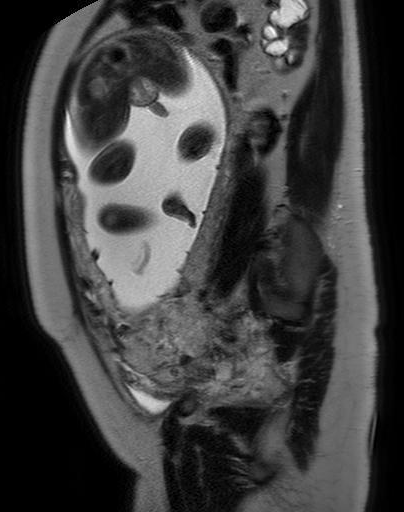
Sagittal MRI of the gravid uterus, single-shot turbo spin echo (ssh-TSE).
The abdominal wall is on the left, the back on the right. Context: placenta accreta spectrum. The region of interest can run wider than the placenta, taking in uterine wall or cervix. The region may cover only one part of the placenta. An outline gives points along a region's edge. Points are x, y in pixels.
- The placenta accreta region of interest spans about 45% of the picture's height.
Position of the placenta accreta region of interest: outline 224,154 225,212 205,280 207,303 248,317 278,367 278,395 194,388 154,394 121,370 86,306 74,228 123,310 145,311 164,302 182,281.